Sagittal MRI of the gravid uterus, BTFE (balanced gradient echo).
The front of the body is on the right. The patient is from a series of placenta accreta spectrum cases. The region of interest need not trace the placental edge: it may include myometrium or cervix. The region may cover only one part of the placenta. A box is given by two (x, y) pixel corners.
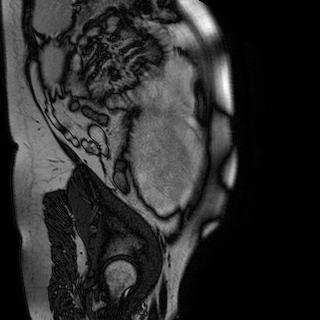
The placenta accreta region of interest spans about 30% of the picture's height.
Placenta accreta region of interest: box (133, 115)-(201, 214).